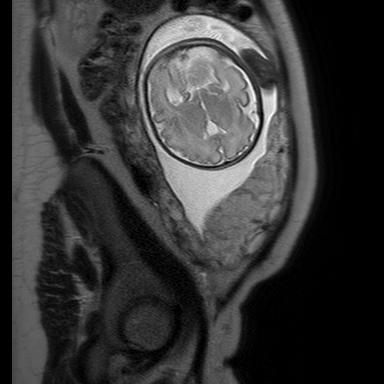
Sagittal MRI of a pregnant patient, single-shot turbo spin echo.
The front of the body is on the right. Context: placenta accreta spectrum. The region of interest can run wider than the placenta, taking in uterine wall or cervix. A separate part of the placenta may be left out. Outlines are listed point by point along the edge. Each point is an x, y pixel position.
Placenta accreta region of interest: outline (280, 114) (271, 117) (267, 153) (254, 165) (253, 175) (204, 219) (204, 239) (196, 259) (200, 265) (241, 261) (264, 241) (287, 191) (288, 121).
Measurements: The region is at most about 35% as thick as it is long. It fills about 5% of the picture.